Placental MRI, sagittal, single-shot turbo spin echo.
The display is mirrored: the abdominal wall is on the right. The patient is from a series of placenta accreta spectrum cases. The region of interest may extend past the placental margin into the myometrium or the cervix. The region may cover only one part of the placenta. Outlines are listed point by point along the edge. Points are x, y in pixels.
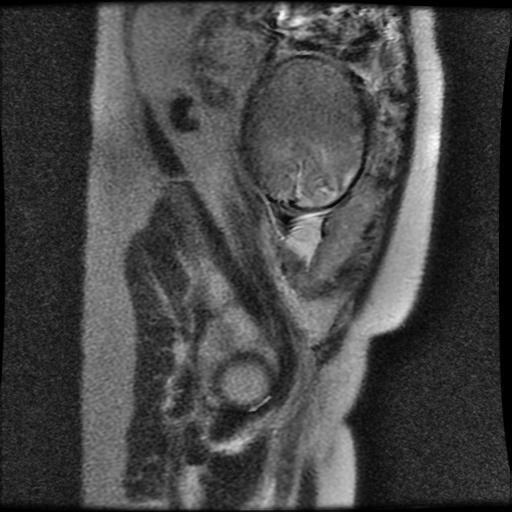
- At its thickest the region of interest for placenta accreta measures about 25% of its long extent.
Position of the region of interest for placenta accreta: outline (381, 102) (363, 178) (328, 219) (309, 266) (299, 267) (271, 231) (291, 290) (323, 294) (357, 279) (376, 242) (392, 171).